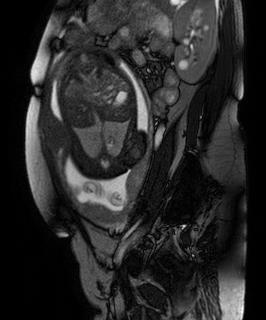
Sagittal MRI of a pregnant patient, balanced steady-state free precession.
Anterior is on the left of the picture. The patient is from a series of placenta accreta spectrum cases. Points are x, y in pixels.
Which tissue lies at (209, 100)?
Paraspinal muscle.
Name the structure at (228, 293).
Subcutaneous fat.
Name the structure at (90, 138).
Fetal trunk.
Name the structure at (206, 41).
Maternal kidney.
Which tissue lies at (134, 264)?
Hip bone.